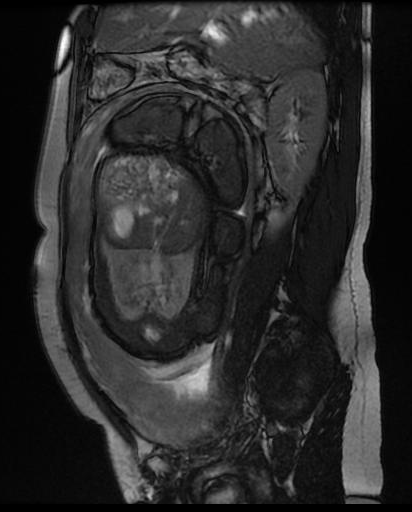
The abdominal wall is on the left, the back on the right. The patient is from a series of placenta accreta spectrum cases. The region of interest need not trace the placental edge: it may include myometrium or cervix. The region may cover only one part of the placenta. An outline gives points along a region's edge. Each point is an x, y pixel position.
Sagittal MRI of a pregnant patient, balanced steady-state free precession.
Measurements: At its thickest the region of interest for placenta accreta measures about 15% of its long extent. It spans about 60% of the picture's height.
Region of interest for placenta accreta: outline 93,148 96,148 86,191 80,291 108,345 145,378 189,404 225,402 221,423 213,435 191,446 161,445 139,434 110,403 89,371 76,340 68,303 66,267 70,176 81,154.